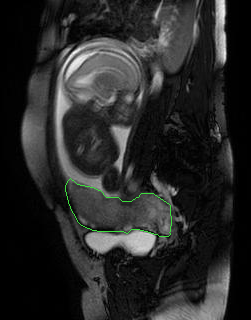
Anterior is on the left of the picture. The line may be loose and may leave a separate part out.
Sagittal MRI of the gravid uterus, BTFE (balanced gradient echo), with an outline drawn in.
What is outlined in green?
The region of interest for placenta accreta. At its thickest the region measures about 30% of its long extent.